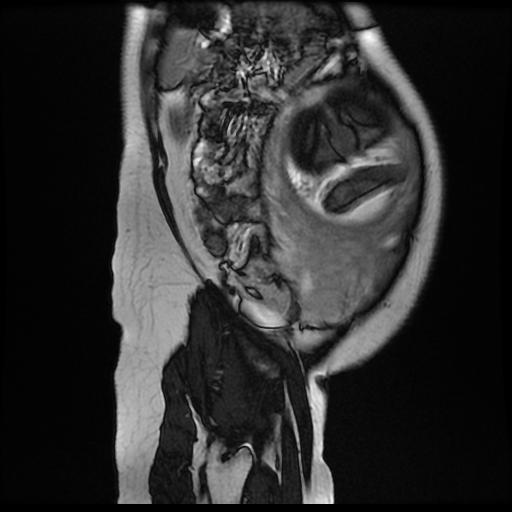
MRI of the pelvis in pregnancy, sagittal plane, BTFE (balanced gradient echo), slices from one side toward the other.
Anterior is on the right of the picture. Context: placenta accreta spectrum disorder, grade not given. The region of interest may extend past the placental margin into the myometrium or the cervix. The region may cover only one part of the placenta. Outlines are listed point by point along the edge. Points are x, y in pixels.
Image 1: region of interest for placenta accreta, outline (288, 109) (276, 116) (262, 147) (268, 256) (286, 279) (301, 326) (334, 326) (390, 282) (412, 229) (418, 156) (410, 136) (405, 187) (379, 222) (363, 230) (333, 226) (308, 211) (283, 173).
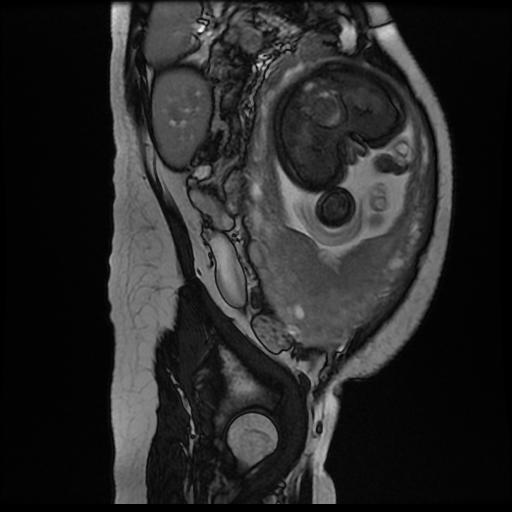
Image 2: region of interest, outline (260, 105) (243, 162) (250, 263) (272, 311) (302, 347) (340, 351) (379, 316) (414, 268) (429, 222) (431, 165) (418, 155) (405, 215) (392, 232) (350, 249) (334, 271) (319, 264) (311, 242) (284, 228).
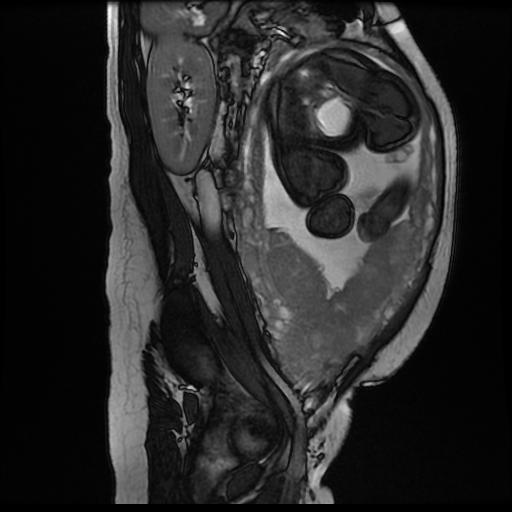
Image 3: region of interest, outline (250, 175) (234, 199) (236, 245) (275, 363) (306, 395) (334, 383) (352, 356) (366, 354) (399, 309) (432, 240) (432, 200) (418, 186) (413, 216) (373, 247) (343, 291) (324, 300) (323, 279) (310, 259) (261, 226) (259, 181).
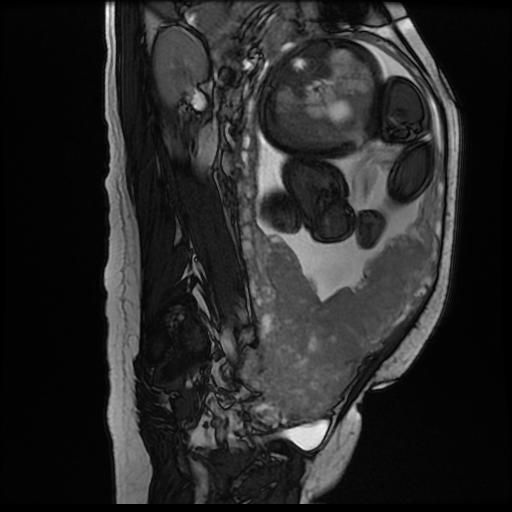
Image 4: region of interest, outline (422, 218) (407, 237) (366, 263) (355, 293) (344, 287) (322, 303) (280, 238) (262, 237) (244, 222) (257, 337) (243, 353) (240, 373) (258, 393) (250, 400) (256, 421) (289, 427) (332, 413) (365, 355) (402, 325) (434, 280) (438, 239).
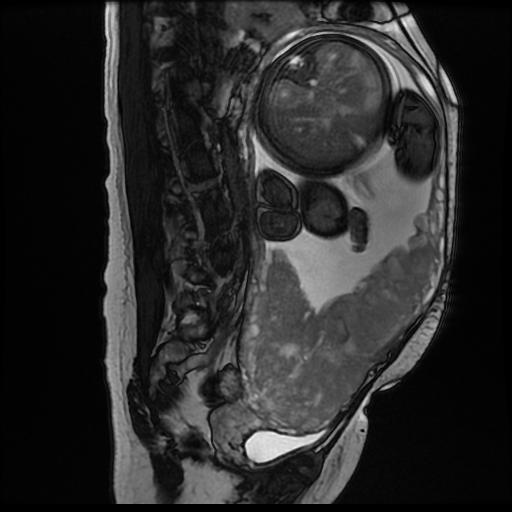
Image 5: region of interest, outline (438, 212) (417, 216) (419, 231) (408, 251) (393, 250) (349, 294) (327, 299) (314, 314) (284, 254) (267, 252) (261, 241) (255, 247) (238, 343) (243, 393) (210, 414) (219, 436) (237, 443) (261, 428) (304, 434) (333, 423) (432, 299) (445, 241).
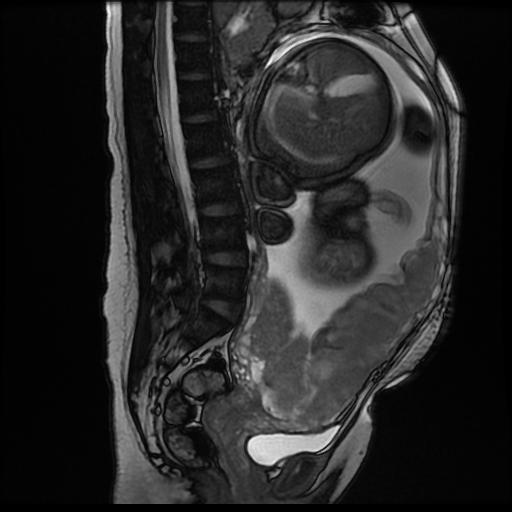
Image 6: region of interest, outline (432, 239) (406, 255) (400, 285) (374, 284) (349, 299) (311, 342) (301, 329) (291, 334) (283, 282) (265, 277) (261, 250) (248, 279) (244, 315) (229, 338) (232, 389) (202, 406) (206, 424) (235, 446) (255, 433) (324, 429) (345, 417) (435, 301) (442, 277).
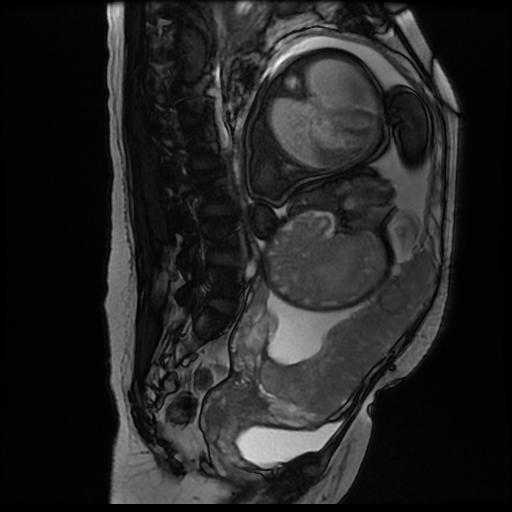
Image 7: region of interest, outline (427, 250) (422, 258) (403, 266) (362, 311) (329, 330) (313, 357) (285, 366) (265, 352) (278, 317) (267, 312) (257, 274) (228, 344) (228, 377) (207, 393) (202, 405) (198, 424) (203, 434) (211, 443) (229, 443) (248, 424) (315, 428) (322, 423) (406, 332) (431, 296) (435, 270).
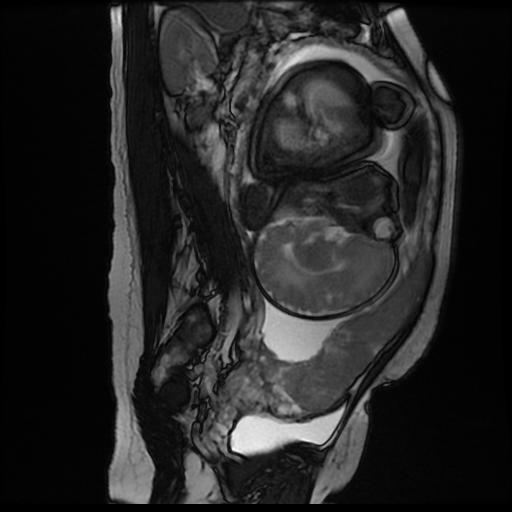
Image 8: region of interest, outline (424, 248) (390, 296) (372, 314) (346, 322) (331, 332) (322, 347) (303, 363) (276, 361) (257, 333) (243, 337) (247, 358) (217, 390) (214, 401) (216, 430) (228, 428) (240, 411) (256, 413) (263, 409) (299, 421) (325, 413) (339, 401) (363, 369) (405, 324) (421, 297) (428, 271).
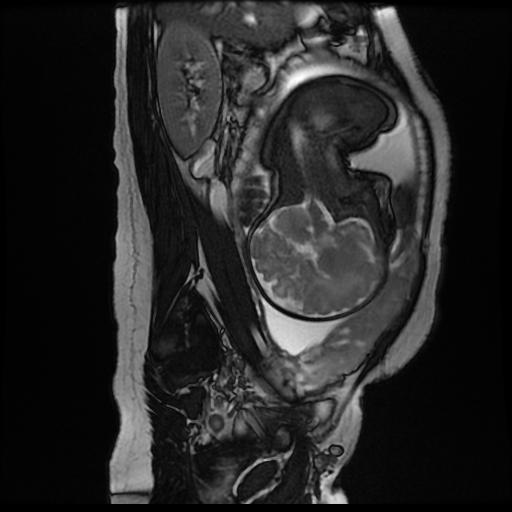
Image 9: region of interest, outline (414, 237) (372, 307) (342, 324) (321, 347) (289, 356) (271, 346) (259, 372) (280, 396) (299, 400) (341, 384) (343, 374) (357, 369) (382, 340) (418, 274).